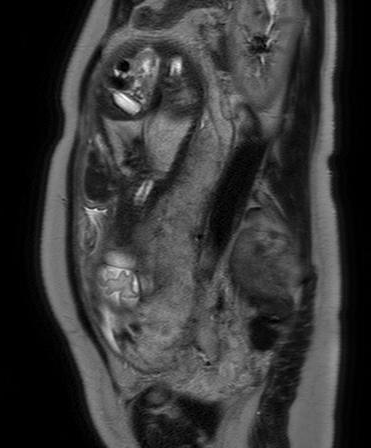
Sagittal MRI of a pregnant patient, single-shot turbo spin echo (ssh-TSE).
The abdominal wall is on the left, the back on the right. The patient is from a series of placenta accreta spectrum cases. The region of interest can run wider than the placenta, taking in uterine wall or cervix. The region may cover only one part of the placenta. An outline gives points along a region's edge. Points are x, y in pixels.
Position of the region of interest for placenta accreta: outline 220,93 231,121 231,145 204,216 194,330 177,363 143,370 124,355 114,324 145,304 142,230 187,171 192,147.
The region takes up about 8% of the picture's area. It spans about 60% of the picture's height.